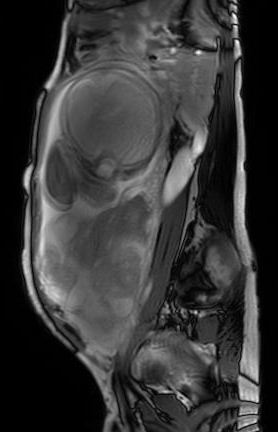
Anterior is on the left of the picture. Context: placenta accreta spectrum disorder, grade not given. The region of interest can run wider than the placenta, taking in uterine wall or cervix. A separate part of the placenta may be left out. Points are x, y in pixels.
Sagittal MRI of a pregnant patient, balanced steady-state free precession.
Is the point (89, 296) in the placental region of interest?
Yes, it lies within the region.
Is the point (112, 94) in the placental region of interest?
No, it lies outside the region.